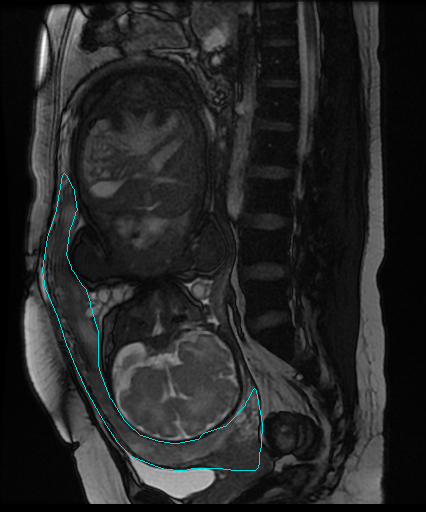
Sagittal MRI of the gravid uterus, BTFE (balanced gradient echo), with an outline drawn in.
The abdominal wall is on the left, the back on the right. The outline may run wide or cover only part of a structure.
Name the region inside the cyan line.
The placenta accreta region of interest. From top to bottom the region covers roughly 55% of the picture. It takes up about 5% of the picture's area.